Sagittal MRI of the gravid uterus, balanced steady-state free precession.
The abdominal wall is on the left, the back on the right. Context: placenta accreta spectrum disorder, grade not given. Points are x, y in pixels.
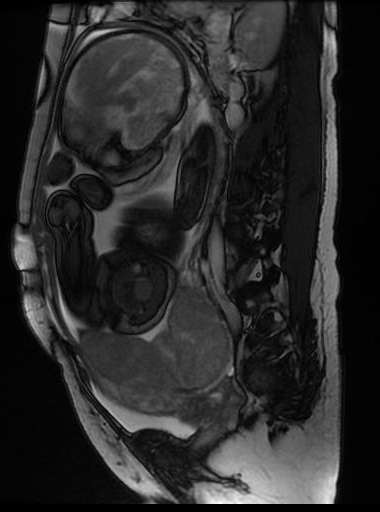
Position of the fetal brain: (99, 90).
Position of the amniotic fluid: (169, 167).
Position of the placenta: (118, 350) and (185, 372).